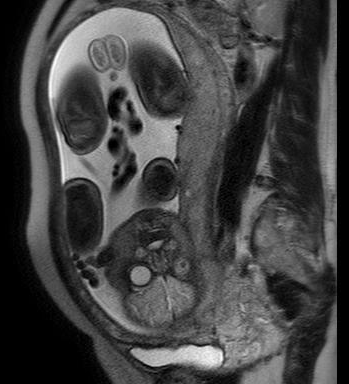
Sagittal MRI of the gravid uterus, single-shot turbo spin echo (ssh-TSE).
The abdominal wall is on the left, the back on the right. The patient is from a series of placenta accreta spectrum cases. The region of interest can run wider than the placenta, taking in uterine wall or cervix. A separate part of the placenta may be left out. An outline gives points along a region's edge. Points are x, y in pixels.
Measurements: The placental region of interest spans about 85% of the picture's height.
Position of the placental region of interest: outline 152,9 171,10 198,31 230,81 228,136 215,179 213,223 224,270 237,270 250,288 249,310 212,342 178,334 196,321 207,303 209,287 180,206 180,129 195,97 174,39.